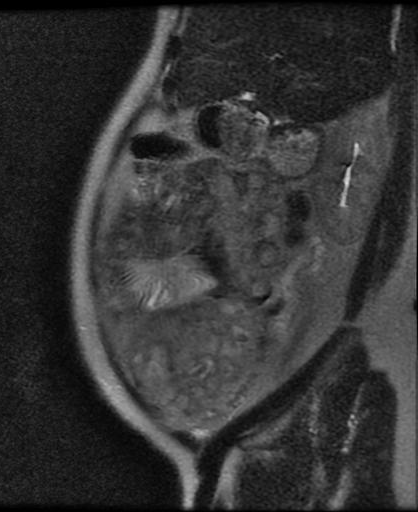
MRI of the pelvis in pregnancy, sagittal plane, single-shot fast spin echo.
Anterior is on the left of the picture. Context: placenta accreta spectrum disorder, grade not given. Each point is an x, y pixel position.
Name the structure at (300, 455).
Hip or thigh muscle.
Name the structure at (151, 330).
Placenta.
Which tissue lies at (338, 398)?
Gluteal muscle.
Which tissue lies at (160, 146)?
Maternal bowel.
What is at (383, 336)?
Subcutaneous fat.